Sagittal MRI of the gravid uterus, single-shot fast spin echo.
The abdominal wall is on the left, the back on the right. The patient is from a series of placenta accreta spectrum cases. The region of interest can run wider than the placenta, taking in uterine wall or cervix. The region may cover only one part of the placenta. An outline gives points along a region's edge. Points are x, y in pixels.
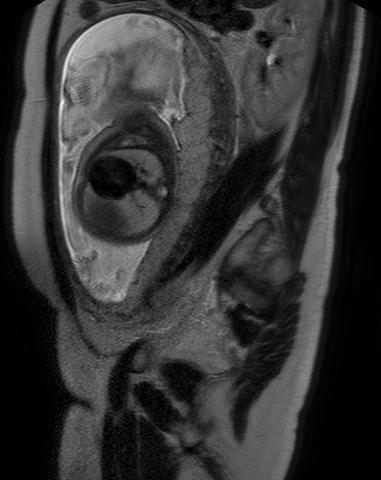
Measurements: At its thickest the placenta accreta region of interest measures about 20% of its long extent.
Placenta accreta region of interest: outline 198,29 221,58 231,85 228,159 203,203 185,256 138,307 115,315 114,307 130,290 151,245 177,209 179,122 188,116 183,97 192,76 186,58 189,35.